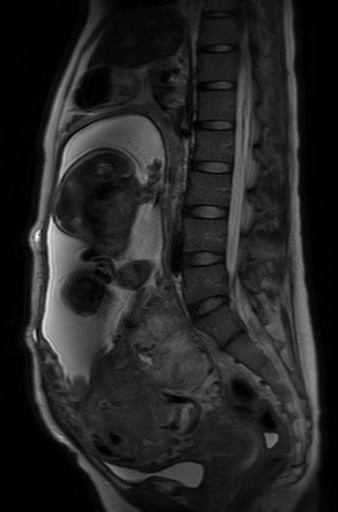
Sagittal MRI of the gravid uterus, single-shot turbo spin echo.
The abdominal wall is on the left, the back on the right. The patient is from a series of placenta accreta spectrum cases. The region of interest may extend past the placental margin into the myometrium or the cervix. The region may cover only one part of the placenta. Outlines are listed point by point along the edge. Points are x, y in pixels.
Measurements: The placental region of interest is at most about 55% as thick as it is long. From top to bottom the region covers roughly 35% of the picture.
Position of the placental region of interest: outline (165, 282) (220, 370) (226, 410) (264, 438) (252, 458) (236, 466) (187, 462) (145, 472) (108, 462) (53, 403) (39, 340) (53, 349) (68, 387) (81, 378) (91, 386) (135, 295).